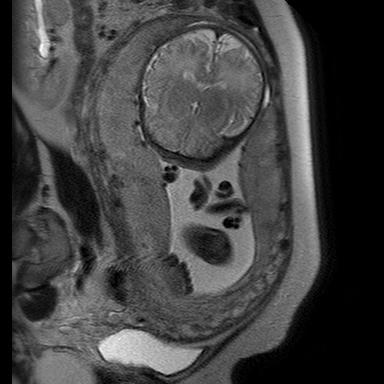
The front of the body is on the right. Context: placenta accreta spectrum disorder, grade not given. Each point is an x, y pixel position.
Sagittal MRI of a pregnant patient, single-shot turbo spin echo.
Maternal kidney: (51, 95).
Fetal brain: (170, 118).
Fetal limb: (213, 246).
Placenta: (126, 248).
Maternal bladder: (144, 350).